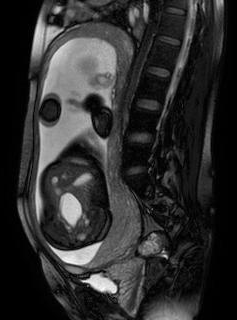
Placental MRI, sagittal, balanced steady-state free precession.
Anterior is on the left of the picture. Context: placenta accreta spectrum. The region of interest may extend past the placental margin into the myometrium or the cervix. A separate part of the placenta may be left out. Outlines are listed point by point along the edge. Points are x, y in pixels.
The region of interest for placenta accreta is at most about 15% as thick as it is long.
{"region of interest for placenta accreta": "outline 94,21 113,23 128,33 135,43 123,98 120,174 137,199 140,228 134,248 135,253 107,267 87,267 84,265 97,255 113,221 112,195 108,179 108,152 114,121 118,80 117,53 109,41 91,35 70,38 57,47 49,56 47,52 50,45 65,29 79,23"}